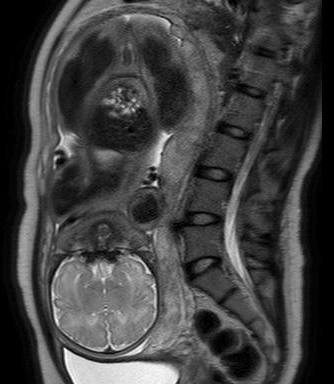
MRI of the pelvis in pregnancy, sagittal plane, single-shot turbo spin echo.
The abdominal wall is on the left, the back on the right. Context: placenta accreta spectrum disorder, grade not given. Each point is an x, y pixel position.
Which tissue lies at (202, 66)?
Placenta.
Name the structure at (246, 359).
Rectum or sigmoid colon.
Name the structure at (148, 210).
Fetal limb.
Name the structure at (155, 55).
Fetal trunk.
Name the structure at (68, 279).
Fetal brain.